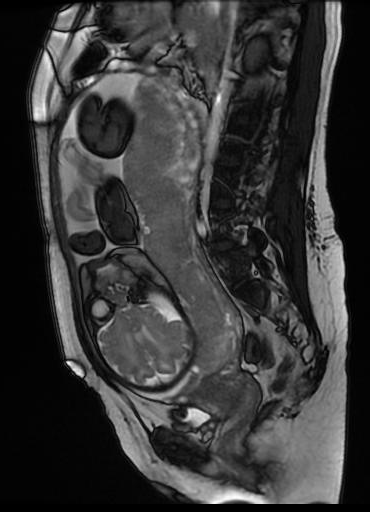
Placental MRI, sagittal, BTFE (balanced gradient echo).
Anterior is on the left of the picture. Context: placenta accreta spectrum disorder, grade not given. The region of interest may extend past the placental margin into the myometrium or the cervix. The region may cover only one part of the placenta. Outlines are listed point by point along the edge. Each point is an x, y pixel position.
Measurements: At its thickest the region of interest for placenta accreta measures about 20% of its long extent. It spans about 65% of the picture's height.
Region of interest for placenta accreta: outline (154, 75) (196, 100) (202, 124) (198, 239) (236, 306) (241, 365) (254, 380) (242, 410) (225, 417) (172, 397) (186, 383) (197, 328) (183, 298) (146, 257) (146, 228) (123, 173) (126, 144) (138, 129) (138, 89).